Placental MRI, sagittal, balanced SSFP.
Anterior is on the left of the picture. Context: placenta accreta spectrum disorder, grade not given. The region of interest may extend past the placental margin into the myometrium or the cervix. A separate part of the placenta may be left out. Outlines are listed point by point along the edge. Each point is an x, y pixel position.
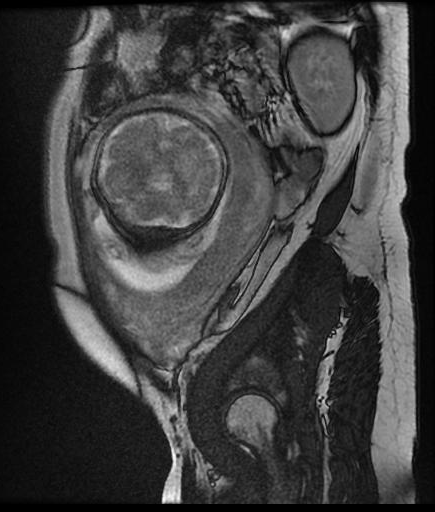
Position of the placental region of interest: outline (165, 91) (213, 92) (253, 133) (264, 150) (271, 178) (270, 216) (261, 242) (213, 306) (186, 359) (173, 367) (152, 360) (123, 337) (96, 297) (91, 274) (93, 245) (124, 291) (144, 295) (173, 292) (191, 275) (220, 233) (234, 164) (215, 121) (198, 108) (173, 103) (144, 103) (108, 113) (124, 103).
- The region spans about 55% of the picture's height.
- It fills about 7% of the picture.